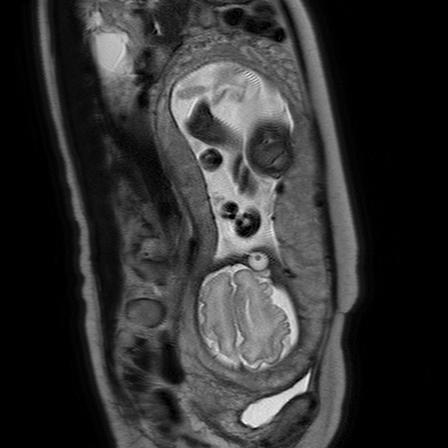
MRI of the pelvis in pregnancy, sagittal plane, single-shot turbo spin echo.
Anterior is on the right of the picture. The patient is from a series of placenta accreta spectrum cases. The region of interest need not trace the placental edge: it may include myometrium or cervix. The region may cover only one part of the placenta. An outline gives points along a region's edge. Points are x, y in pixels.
The placental region of interest takes up about 8% of the picture's area.
Position of the placental region of interest: outline 163,91 158,102 157,129 195,222 195,255 181,301 178,333 187,399 194,408 206,412 244,407 290,385 310,363 319,341 328,285 316,141 301,108 295,157 279,199 279,228 307,325 305,344 298,355 272,373 236,373 208,353 198,333 197,291 213,247 213,217 197,163 168,110.